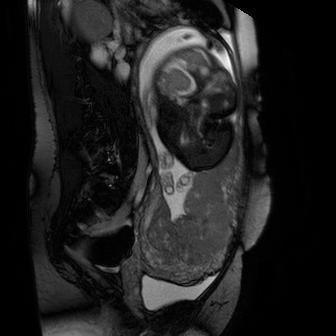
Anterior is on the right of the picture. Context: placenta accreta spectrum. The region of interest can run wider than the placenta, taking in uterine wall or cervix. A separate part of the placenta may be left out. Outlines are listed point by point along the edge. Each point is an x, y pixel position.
Placental MRI, sagittal, BTFE (balanced gradient echo).
At its thickest the placenta accreta region of interest measures about 40% of its long extent.
Placenta accreta region of interest: outline 236,133 226,160 196,178 186,199 189,214 178,220 170,218 158,181 149,173 139,209 138,255 142,270 151,278 188,285 218,270 237,219 242,157.